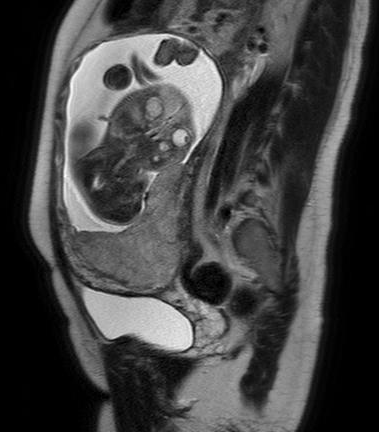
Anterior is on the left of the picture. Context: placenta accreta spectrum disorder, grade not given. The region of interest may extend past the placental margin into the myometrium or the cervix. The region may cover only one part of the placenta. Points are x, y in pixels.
Placental MRI, sagittal, single-shot fast spin echo.
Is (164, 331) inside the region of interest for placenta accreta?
No.
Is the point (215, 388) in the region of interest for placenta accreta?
No, it is outside.
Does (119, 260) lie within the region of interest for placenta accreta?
Yes, it is inside.